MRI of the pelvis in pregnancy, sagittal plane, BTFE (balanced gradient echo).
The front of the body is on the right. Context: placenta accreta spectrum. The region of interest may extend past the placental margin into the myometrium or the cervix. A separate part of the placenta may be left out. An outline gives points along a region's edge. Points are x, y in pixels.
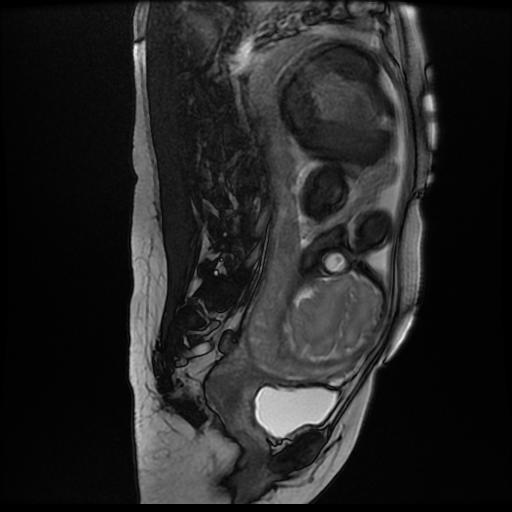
Placenta accreta region of interest: outline (302, 34) (258, 46) (246, 60) (241, 83) (248, 117) (264, 155) (272, 207) (263, 267) (239, 338) (204, 382) (208, 403) (215, 409) (240, 404) (257, 380) (294, 386) (329, 374) (284, 360) (276, 340) (279, 313) (299, 246) (294, 168) (276, 109) (274, 84) (281, 66) (311, 38).
At its thickest the region measures about 15% of its long extent.